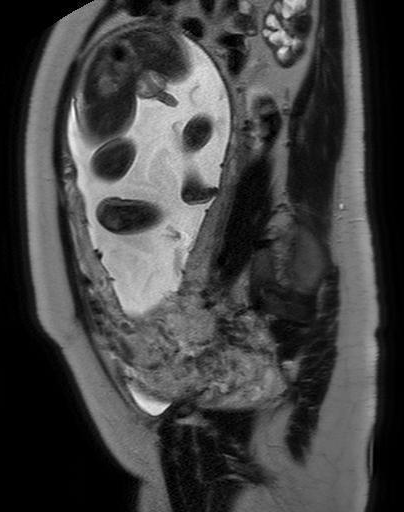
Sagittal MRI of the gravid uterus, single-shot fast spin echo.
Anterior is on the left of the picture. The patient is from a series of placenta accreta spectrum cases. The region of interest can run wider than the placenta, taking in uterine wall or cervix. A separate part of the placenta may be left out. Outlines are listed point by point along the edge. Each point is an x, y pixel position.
Position of the region of interest for placenta accreta: outline 69,163 86,232 118,302 137,318 176,297 207,212 227,186 225,219 205,276 226,304 254,315 271,342 281,370 275,394 259,405 224,411 135,382 98,321 78,263 67,206.
The region fills about 10% of the picture.